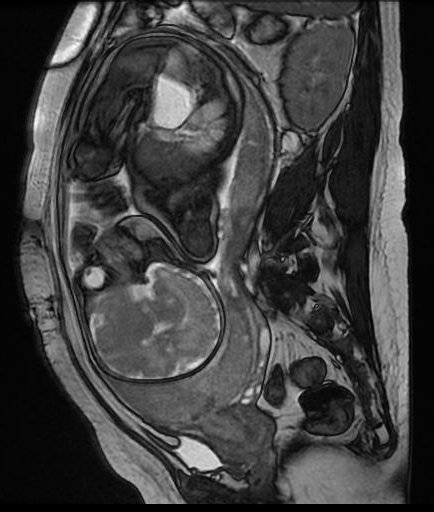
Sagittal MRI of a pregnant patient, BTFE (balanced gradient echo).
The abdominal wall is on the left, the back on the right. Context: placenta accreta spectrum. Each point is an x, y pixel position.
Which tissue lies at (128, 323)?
Fetal brain.
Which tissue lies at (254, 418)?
Cervix.
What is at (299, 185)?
Iliopsoas muscle.
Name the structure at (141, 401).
Placenta.
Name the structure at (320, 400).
Rectum or sigmoid colon.